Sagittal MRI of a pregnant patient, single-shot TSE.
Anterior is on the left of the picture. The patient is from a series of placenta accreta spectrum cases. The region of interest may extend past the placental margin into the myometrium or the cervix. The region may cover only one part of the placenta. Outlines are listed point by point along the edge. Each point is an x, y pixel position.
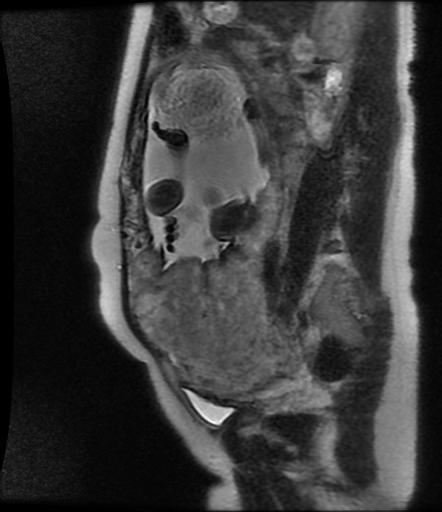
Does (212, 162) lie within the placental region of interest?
No, it is outside.
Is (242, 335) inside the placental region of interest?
Yes, it lies within the region.
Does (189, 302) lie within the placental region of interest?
Yes.
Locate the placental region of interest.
Placental region of interest: outline 276,180 280,217 264,251 265,302 297,343 298,361 287,383 251,394 215,394 184,376 131,320 129,262 143,249 155,250 160,273 182,258 199,265 220,259 260,220 261,198.